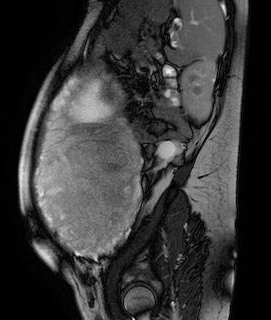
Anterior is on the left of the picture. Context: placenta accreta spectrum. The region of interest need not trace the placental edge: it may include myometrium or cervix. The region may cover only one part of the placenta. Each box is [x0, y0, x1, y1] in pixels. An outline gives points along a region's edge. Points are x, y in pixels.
MRI of the pelvis in pregnancy, sagittal plane, balanced steady-state free precession, slices from one side toward the other.
Image 1: region of interest for placenta accreta, box [35, 119, 142, 260].
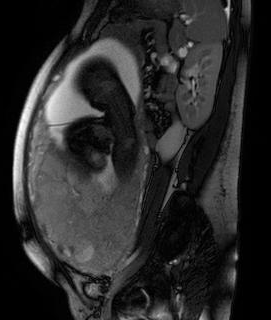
Image 2: region of interest, box [30, 141, 149, 276].
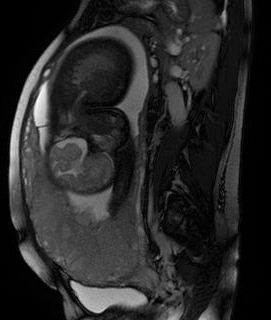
Image 3: region of interest, outline 37,166 76,214 87,212 99,227 109,219 115,221 131,200 138,248 135,270 124,280 110,285 80,281 43,250 28,208 28,191.
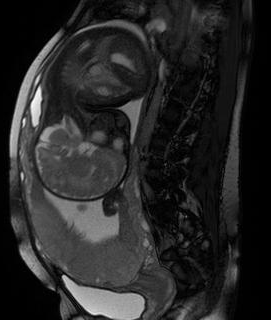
Image 4: region of interest, outline 135,147 154,251 174,279 170,296 158,299 147,292 78,282 55,265 38,244 26,209 26,193 31,188 47,199 77,240 92,245 118,240 121,199.
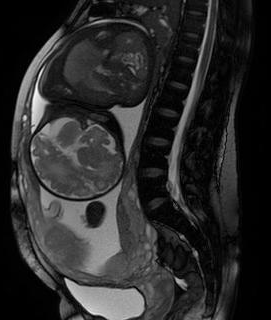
Image 5: region of interest, outline 135,153 138,154 134,164 138,201 142,213 156,230 156,260 153,271 147,280 135,286 86,284 63,274 49,262 41,249 42,237 56,224 73,230 81,243 81,262 71,266 79,271 102,278 108,273 105,261 124,249 116,209 130,161.
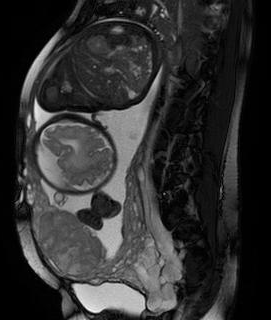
Image 6: region of interest, box [36, 210, 103, 279].
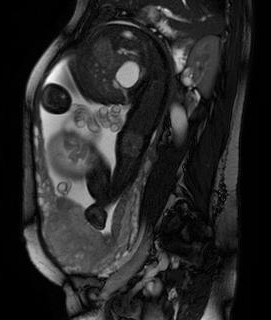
Image 7: region of interest, box [41, 192, 133, 275].
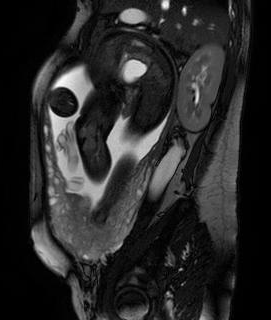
Image 8: region of interest, outline 128,185 145,190 121,244 100,260 84,260 69,251 52,223 56,202 65,194 82,196 89,205 87,220 100,230.
The region is largest on image 1.